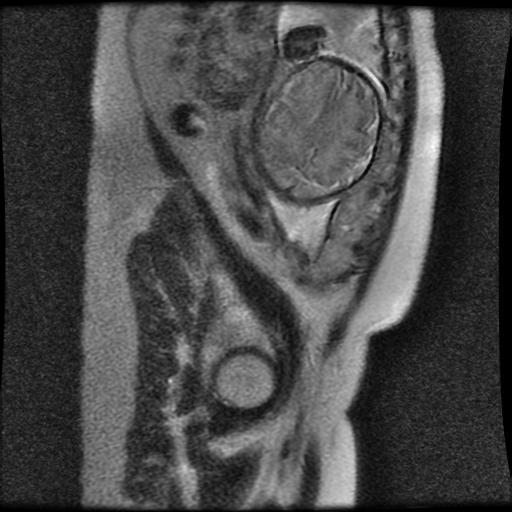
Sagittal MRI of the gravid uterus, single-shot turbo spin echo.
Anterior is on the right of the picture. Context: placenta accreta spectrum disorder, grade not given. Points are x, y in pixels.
Fetal brain: (341, 126).
Subcutaneous fat: (124, 188) and (112, 303).
Amniotic fluid: (306, 225).
Placenta: (352, 270).
Iliopsoas muscle: (273, 308).
Gluteal muscle: (154, 368).
Hip bone: (224, 418).